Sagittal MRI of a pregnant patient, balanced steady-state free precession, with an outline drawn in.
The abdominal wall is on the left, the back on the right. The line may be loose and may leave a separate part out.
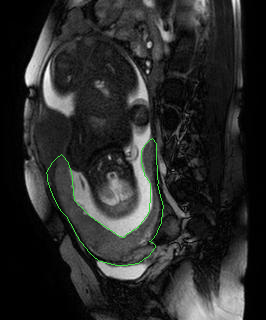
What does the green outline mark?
The placenta accreta region of interest. It takes up about 5% of the picture's area. From top to bottom the region covers roughly 40% of the picture.